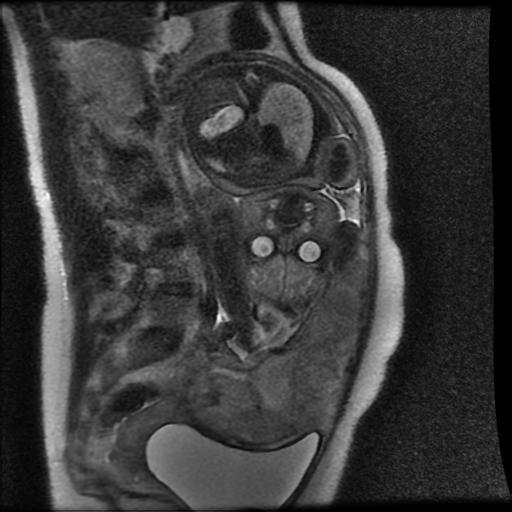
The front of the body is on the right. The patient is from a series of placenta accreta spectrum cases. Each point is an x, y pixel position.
Placental MRI, sagittal, single-shot turbo spin echo.
Position of the placenta: (255, 419).
Position of the rectum or sigmoid colon: (97, 452).
Position of the maternal bladder: (252, 476).